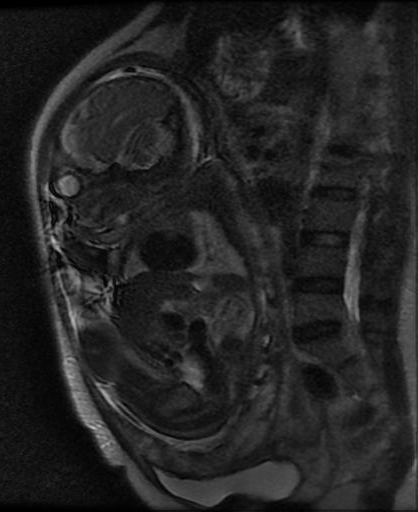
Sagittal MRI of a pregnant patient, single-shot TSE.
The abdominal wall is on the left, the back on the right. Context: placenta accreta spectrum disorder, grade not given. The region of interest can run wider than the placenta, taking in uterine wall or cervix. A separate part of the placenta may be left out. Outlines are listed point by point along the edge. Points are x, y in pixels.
Placenta accreta region of interest: outline (281, 333) (323, 427) (320, 454) (275, 457) (215, 478) (179, 477) (157, 466) (126, 439) (111, 415) (182, 452) (208, 451) (224, 444) (264, 382) (273, 345).
The region spans about 30% of the picture's height. At its thickest the region measures about 35% of its long extent.